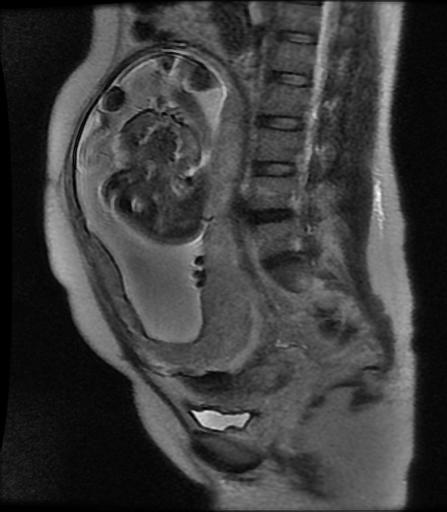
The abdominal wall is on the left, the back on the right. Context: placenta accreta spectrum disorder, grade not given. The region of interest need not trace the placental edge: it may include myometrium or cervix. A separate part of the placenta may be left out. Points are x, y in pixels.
MRI of the pelvis in pregnancy, sagittal plane, single-shot fast spin echo.
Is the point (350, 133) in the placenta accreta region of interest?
No, it is outside.
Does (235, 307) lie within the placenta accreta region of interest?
Yes, it is inside.